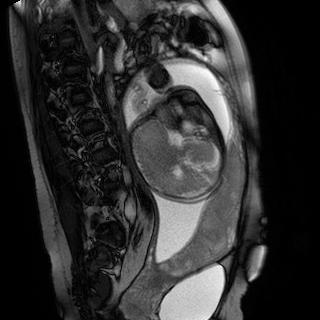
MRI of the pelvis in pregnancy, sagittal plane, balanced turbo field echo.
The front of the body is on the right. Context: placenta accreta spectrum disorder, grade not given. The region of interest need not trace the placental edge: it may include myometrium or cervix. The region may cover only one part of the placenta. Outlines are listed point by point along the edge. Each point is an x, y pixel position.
Measurements: The placental region of interest fills about 6% of the picture.
Position of the placental region of interest: outline 235,142 225,180 205,207 193,242 158,266 152,241 136,278 124,290 125,316 144,315 179,280 219,260 234,246 247,179 244,158.